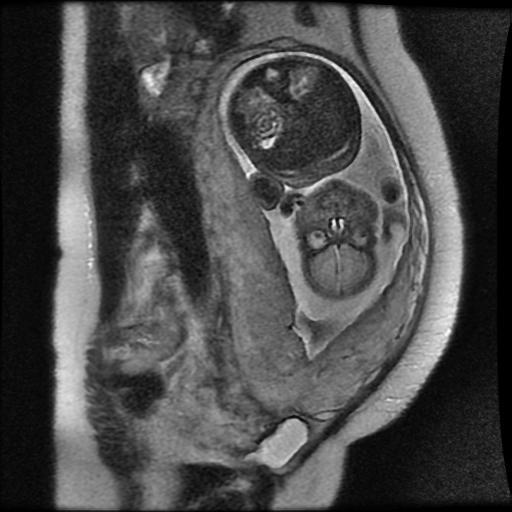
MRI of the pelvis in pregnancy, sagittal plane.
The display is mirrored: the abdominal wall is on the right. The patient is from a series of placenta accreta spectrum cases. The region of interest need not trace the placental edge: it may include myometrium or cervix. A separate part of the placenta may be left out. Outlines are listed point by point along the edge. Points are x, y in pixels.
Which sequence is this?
Single-shot TSE.
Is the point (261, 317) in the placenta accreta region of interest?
Yes, it lies within the region.
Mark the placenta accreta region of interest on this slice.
Placenta accreta region of interest: outline (200, 116) (192, 149) (220, 287) (221, 388) (229, 417) (259, 440) (286, 419) (324, 418) (366, 387) (409, 323) (419, 292) (420, 245) (412, 229) (384, 295) (333, 348) (306, 360) (264, 215) (217, 128).